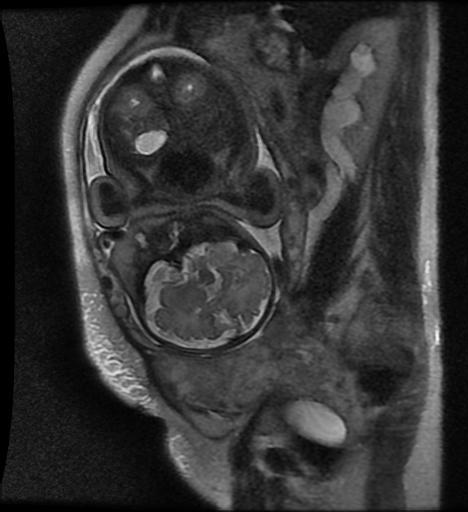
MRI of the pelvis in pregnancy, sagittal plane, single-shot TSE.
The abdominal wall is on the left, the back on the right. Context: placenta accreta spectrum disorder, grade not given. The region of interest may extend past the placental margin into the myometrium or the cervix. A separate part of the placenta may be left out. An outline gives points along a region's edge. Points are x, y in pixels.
At its thickest the placental region of interest measures about 35% of its long extent. It spans about 25% of the picture's height.
Position of the placental region of interest: outline 289,295 303,312 303,342 265,395 239,413 223,413 169,394 154,372 152,352 220,356 258,338 277,301.